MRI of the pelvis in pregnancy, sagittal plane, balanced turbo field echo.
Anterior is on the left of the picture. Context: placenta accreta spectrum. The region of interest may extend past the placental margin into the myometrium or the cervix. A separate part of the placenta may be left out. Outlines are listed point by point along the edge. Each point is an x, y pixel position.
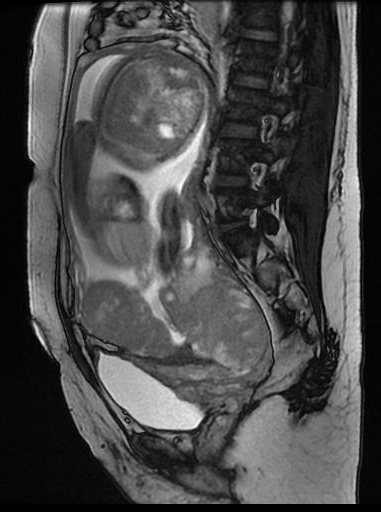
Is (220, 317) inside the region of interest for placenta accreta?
Yes.
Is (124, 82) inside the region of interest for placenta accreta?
No.
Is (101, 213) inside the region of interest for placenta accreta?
No.
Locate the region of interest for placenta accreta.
Region of interest for placenta accreta: outline 190,175 208,235 250,289 265,320 270,348 271,369 245,405 228,410 213,411 181,400 169,386 125,358 113,343 91,333 78,311 77,287 82,282 122,283 143,297 150,315 163,323 176,347 185,344 186,336 160,291 171,280 193,238 193,225 180,201 181,186.